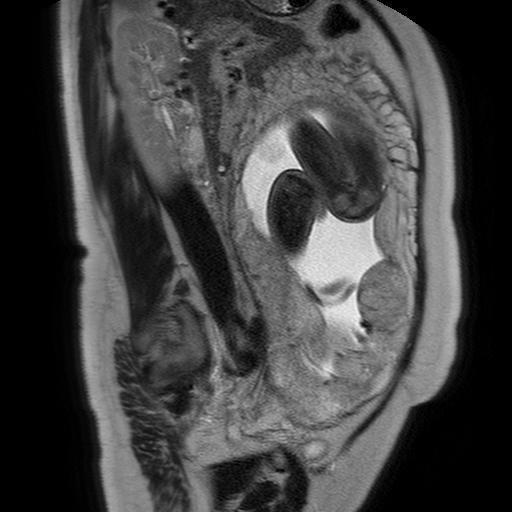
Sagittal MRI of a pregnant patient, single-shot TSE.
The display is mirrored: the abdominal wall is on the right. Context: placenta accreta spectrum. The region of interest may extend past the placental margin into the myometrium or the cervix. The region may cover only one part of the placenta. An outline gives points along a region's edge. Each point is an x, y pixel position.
The placenta accreta region of interest fills about 7% of the picture.
Placenta accreta region of interest: outline 235,176 233,246 261,309 270,380 286,412 306,422 345,416 394,371 410,332 416,268 394,243 374,263 362,280 369,333 320,371 314,362 326,341 323,316 253,225.